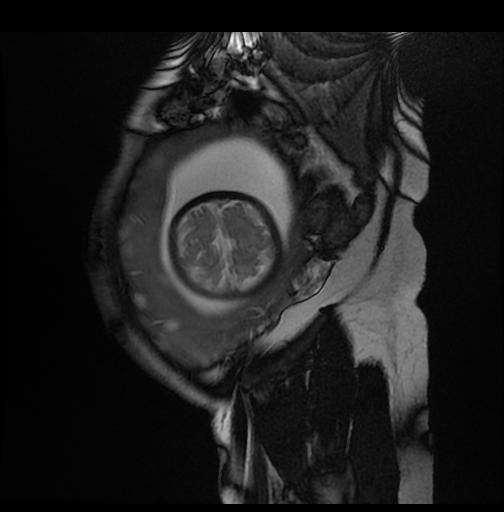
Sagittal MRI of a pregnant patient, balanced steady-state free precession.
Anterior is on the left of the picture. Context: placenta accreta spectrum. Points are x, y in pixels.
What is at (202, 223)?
Fetal brain.
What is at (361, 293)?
Subcutaneous fat.
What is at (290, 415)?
Hip or thigh muscle.
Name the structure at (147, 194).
Placenta.
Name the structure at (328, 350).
Gluteal muscle.